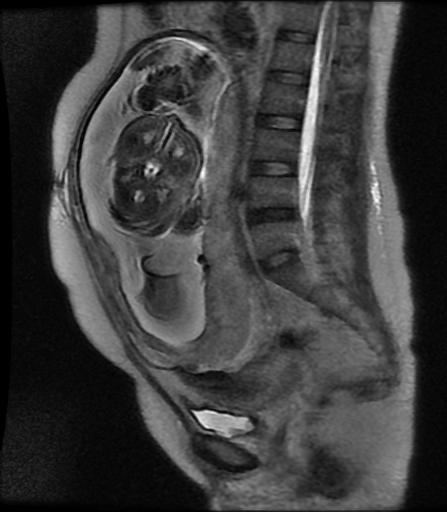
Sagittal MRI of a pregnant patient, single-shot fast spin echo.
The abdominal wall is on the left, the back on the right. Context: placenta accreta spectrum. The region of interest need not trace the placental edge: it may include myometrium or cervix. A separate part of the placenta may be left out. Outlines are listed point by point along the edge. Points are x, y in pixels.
Position of the region of interest for placenta accreta: outline (234, 84) (241, 111) (235, 180) (240, 225) (271, 306) (276, 333) (270, 353) (291, 367) (276, 402) (256, 408) (222, 404) (180, 380) (175, 368) (153, 365) (130, 339) (91, 256) (98, 233) (115, 249) (117, 290) (126, 310) (155, 340) (183, 345) (206, 327) (200, 172) (210, 129).
The region fills about 9% of the picture. It spans about 65% of the picture's height.